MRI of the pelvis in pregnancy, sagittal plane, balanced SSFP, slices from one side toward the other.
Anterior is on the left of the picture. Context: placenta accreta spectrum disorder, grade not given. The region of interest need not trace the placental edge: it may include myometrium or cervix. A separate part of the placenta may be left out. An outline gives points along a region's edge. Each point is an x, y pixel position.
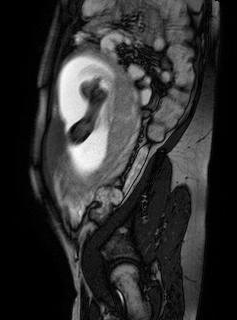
Image 1: region of interest for placenta accreta, outline 91,44 108,51 128,75 136,93 138,124 136,141 124,170 117,178 99,188 86,202 79,222 68,218 57,201 52,173 66,150 72,168 81,181 92,175 106,157 114,108 116,68 107,59 87,54 84,51.
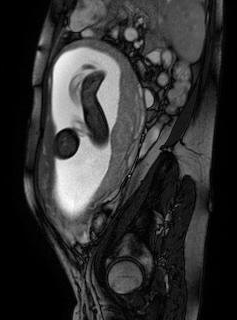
Image 2: region of interest, outline 84,38 101,38 122,53 142,87 144,105 141,145 132,165 113,198 103,203 90,216 89,203 98,192 109,167 111,134 117,122 121,99 121,68 116,58 95,46 82,45 63,49.
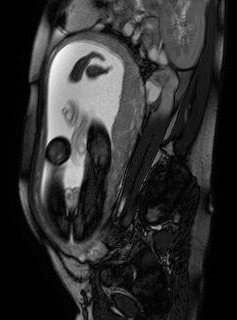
Image 3: region of interest, outline 90,28 110,32 125,45 137,64 145,88 145,117 117,203 111,217 102,226 112,159 112,128 121,104 126,59 99,42 74,39 60,47 59,44 69,34.
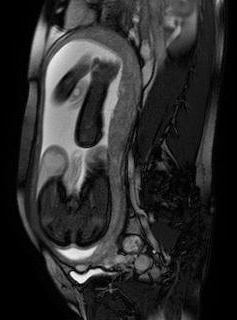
Image 4: region of interest, outline 94,25 118,32 124,37 137,57 141,86 127,145 125,227 122,237 118,240 115,255 95,265 88,263 88,261 101,246 113,214 113,196 108,174 108,149 110,129 119,99 125,63 121,55 112,48 89,38 69,39 59,46 47,61 48,51 61,36 73,29.
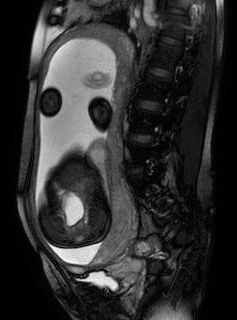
Image 5: region of interest, outline 91,22 99,22 124,32 135,45 137,66 122,117 124,172 138,214 134,245 119,263 100,268 87,266 102,247 114,218 112,193 106,171 106,141 113,117 118,61 113,48 105,39 76,36 65,39 46,62 49,48 56,38 82,23.
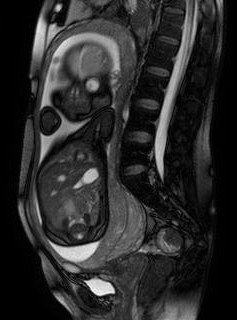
Image 6: region of interest, outline 99,18 126,28 137,42 122,102 115,162 117,180 131,192 145,215 143,235 133,252 142,260 141,276 137,286 127,289 105,275 69,272 61,264 87,261 100,247 111,222 108,168 123,77 120,48 107,33 76,32 52,52 49,47 69,25.
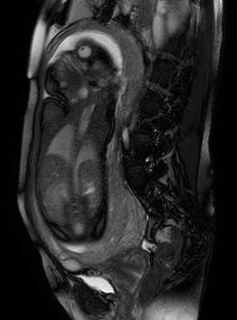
Image 7: region of interest, outline 89,18 122,27 138,40 143,54 142,86 120,129 121,174 145,213 143,235 135,248 147,252 148,259 134,290 113,275 89,267 71,271 57,254 57,244 80,255 92,253 108,238 108,172 117,141 118,110 126,90 122,51 115,38 97,29 79,29 57,42 56,38.
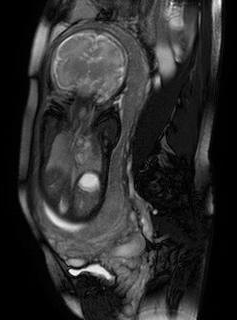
Image 8: region of interest, outline 84,18 98,18 114,23 138,40 150,80 126,154 124,177 132,202 125,233 106,252 92,257 79,267 73,267 63,262 78,236 94,221 105,201 112,155 121,139 123,97 131,69 128,47 116,30 101,25 82,25 65,36 65,30 70,25.
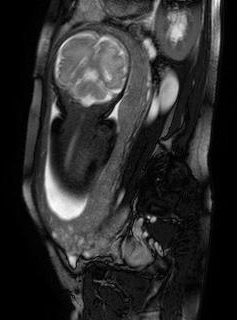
Image 9: region of interest, outline 95,22 112,23 126,29 142,46 149,71 145,112 121,171 112,206 107,219 101,225 101,231 83,256 62,249 49,236 43,215 45,210 67,224 79,218 119,141 120,108 131,84 133,57 122,39 99,28.
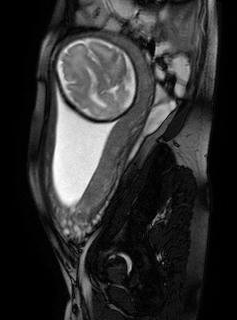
Image 10: region of interest, outline 98,30 114,32 130,40 145,55 152,74 152,100 143,127 96,222 81,242 75,242 68,241 60,231 51,210 68,211 77,208 98,167 108,137 116,123 136,106 141,95 139,67 130,52 114,40 97,35.
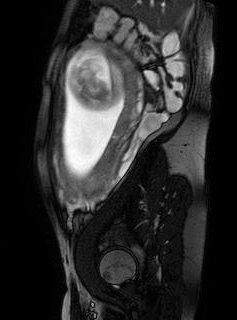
Image 11: region of interest, outline 113,44 140,69 143,96 138,121 117,165 113,184 105,197 89,209 68,206 59,194 57,169 77,180 90,179 126,107 123,69 117,57 108,49.